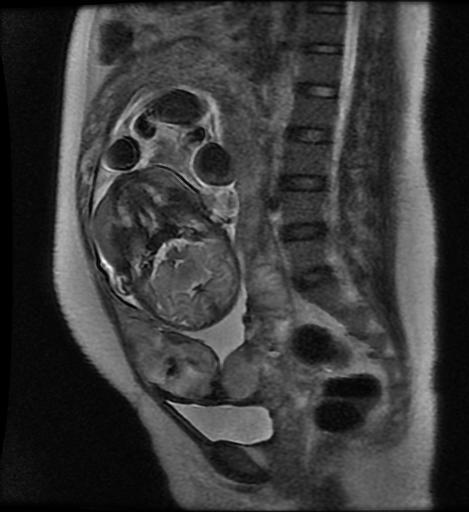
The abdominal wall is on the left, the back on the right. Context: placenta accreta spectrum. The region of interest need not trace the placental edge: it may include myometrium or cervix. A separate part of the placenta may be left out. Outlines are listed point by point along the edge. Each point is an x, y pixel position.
Placental MRI, sagittal, single-shot TSE.
Placental region of interest: outline (228, 102) (237, 102) (263, 164) (267, 211) (294, 323) (290, 396) (239, 402) (182, 400) (160, 391) (142, 374) (130, 355) (111, 296) (186, 339) (205, 345) (218, 355) (220, 368) (242, 352) (250, 289) (236, 170) (227, 143) (229, 122) (224, 103).
The region fills about 7% of the picture. It spans about 60% of the picture's height.